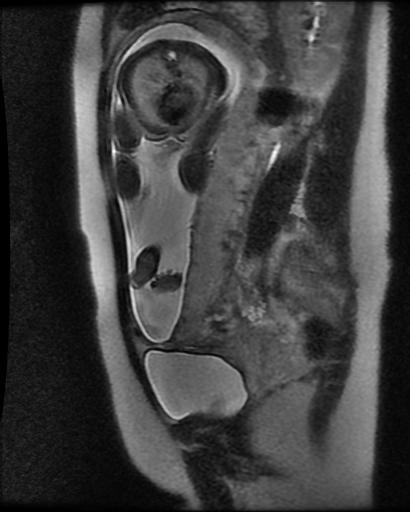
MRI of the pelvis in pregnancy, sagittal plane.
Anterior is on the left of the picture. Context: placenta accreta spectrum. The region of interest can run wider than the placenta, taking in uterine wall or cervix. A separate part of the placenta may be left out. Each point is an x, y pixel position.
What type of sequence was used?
Single-shot fast spin echo.
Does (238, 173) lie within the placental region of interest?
Yes, it is inside.
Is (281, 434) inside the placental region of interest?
No, it lies outside the region.
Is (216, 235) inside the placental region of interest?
Yes.